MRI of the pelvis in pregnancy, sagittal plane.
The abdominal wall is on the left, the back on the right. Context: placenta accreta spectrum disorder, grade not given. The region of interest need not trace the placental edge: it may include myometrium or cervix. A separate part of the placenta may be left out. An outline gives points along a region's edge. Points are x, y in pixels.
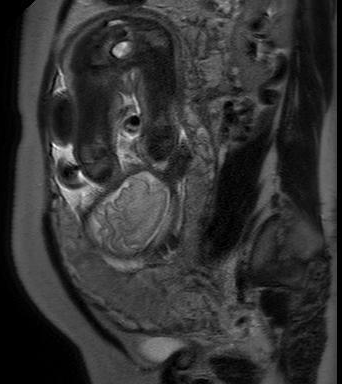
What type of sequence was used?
Single-shot TSE.
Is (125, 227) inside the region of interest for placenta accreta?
No, it lies outside the region.
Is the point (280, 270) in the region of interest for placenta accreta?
No.
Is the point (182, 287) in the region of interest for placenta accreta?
Yes.
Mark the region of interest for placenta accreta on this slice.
Region of interest for placenta accreta: outline 203,149 213,151 215,174 203,207 198,259 210,275 216,297 216,329 176,337 134,331 72,276 49,207 52,192 72,213 92,253 111,270 131,275 171,266 181,241 190,167.